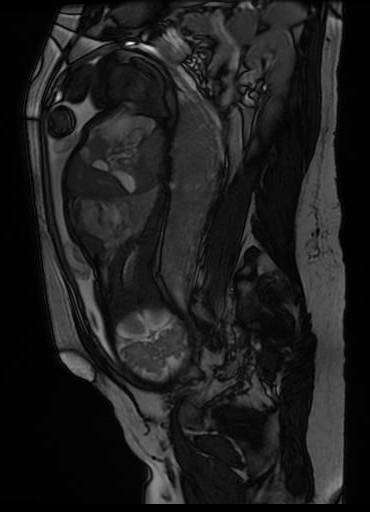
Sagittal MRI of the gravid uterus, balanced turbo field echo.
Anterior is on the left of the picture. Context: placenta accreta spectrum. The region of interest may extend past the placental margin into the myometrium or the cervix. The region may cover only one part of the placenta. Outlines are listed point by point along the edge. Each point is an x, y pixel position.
At its thickest the placenta accreta region of interest measures about 20% of its long extent.
{"placenta accreta region of interest": "outline 190,79 214,108 222,137 222,173 212,197 203,246 191,271 191,303 199,338 166,281 165,267 173,151"}